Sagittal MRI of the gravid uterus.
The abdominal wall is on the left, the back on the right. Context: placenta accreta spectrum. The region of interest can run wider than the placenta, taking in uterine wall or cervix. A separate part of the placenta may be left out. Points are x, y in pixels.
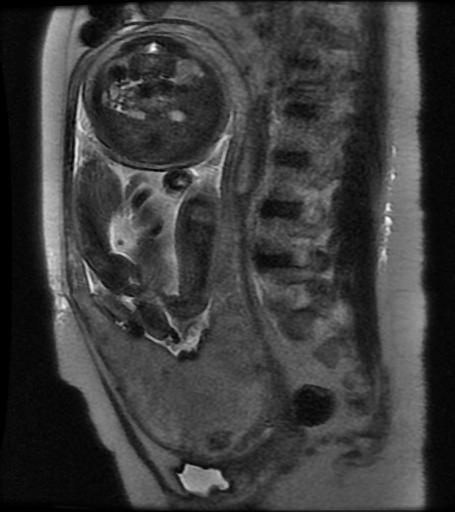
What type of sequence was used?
Single-shot TSE.
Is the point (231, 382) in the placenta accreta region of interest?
Yes, it is inside.
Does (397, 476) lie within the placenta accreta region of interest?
No, it lies outside the region.